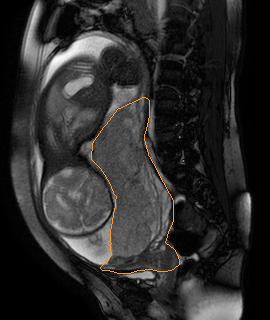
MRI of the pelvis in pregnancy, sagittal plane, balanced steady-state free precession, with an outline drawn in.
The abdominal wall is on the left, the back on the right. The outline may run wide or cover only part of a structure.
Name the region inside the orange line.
The placenta accreta region of interest. At its thickest the region measures about 30% of its long extent.